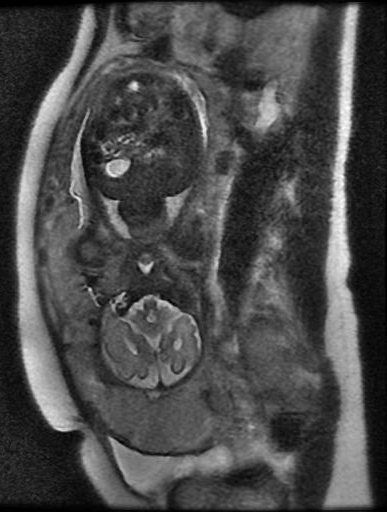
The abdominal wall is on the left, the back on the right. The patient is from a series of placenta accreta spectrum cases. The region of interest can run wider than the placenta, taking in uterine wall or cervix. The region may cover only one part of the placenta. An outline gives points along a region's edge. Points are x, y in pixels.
Sagittal MRI of the gravid uterus.
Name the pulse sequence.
Single-shot turbo spin echo (ssh-TSE).
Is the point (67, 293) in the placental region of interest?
Yes, it is inside.
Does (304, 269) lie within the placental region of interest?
No, it is outside.
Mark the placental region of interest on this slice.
Placental region of interest: outline 70,201 76,205 71,250 90,291 91,357 98,376 105,384 166,399 182,394 211,367 235,409 229,432 216,446 191,454 149,452 96,425 69,375 40,278 41,231 51,210.